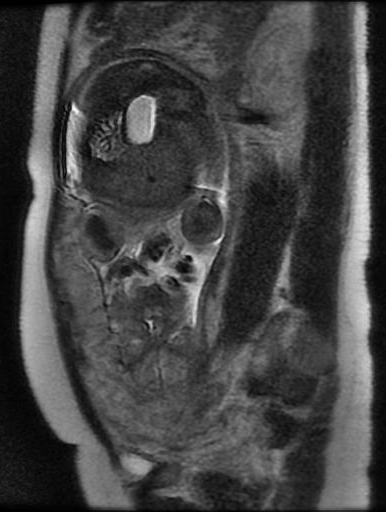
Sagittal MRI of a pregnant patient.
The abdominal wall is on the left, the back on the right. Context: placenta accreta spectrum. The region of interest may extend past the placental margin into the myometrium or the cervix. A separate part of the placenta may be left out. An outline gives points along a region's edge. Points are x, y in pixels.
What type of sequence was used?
Single-shot fast spin echo.
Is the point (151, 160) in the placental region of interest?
No, it is outside.
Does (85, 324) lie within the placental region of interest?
Yes, it is inside.
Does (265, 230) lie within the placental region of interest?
No.
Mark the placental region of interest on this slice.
Placental region of interest: outline 55,202 75,203 80,247 135,395 173,396 196,376 212,348 198,410 184,434 138,437 112,423 100,403 82,370 67,326 64,289 52,256.